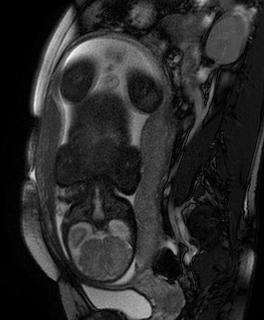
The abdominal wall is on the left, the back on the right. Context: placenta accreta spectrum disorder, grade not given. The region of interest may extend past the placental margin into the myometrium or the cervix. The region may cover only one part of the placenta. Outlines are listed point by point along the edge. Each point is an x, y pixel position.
Sagittal MRI of a pregnant patient, balanced steady-state free precession.
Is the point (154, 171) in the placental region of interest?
Yes, it is inside.
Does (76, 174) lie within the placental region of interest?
No.
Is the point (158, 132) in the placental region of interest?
Yes, it lies within the region.
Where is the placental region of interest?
Placental region of interest: outline (172, 106) (172, 144) (158, 204) (161, 227) (148, 267) (169, 285) (180, 288) (183, 299) (176, 306) (166, 306) (135, 289) (131, 280) (136, 272) (138, 226) (134, 198) (143, 169) (142, 132) (149, 118).